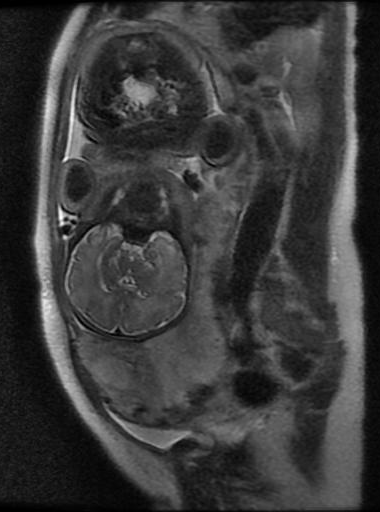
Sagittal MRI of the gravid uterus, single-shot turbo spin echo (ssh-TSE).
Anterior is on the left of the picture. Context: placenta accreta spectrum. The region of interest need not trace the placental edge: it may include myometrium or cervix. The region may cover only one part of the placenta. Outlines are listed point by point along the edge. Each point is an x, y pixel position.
The placenta accreta region of interest is at most about 35% as thick as it is long.
Placenta accreta region of interest: outline (229, 184) (236, 210) (222, 257) (228, 322) (222, 392) (196, 421) (159, 427) (132, 421) (109, 409) (77, 363) (73, 340) (82, 332) (118, 347) (146, 343) (186, 317) (203, 246) (201, 202).